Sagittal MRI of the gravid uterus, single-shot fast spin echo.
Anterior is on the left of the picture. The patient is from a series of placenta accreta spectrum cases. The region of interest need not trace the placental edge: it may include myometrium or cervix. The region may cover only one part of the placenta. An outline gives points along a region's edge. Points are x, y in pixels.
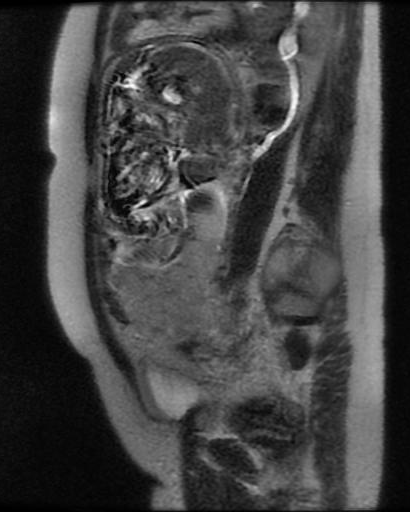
Position of the region of interest for placenta accreta: outline (236, 176) (240, 194) (223, 279) (227, 303) (244, 323) (248, 356) (229, 386) (207, 385) (133, 350) (112, 327) (100, 251) (123, 265) (174, 263) (185, 255) (191, 215) (215, 207) (219, 191).
Measurements: The region fills about 8% of the picture.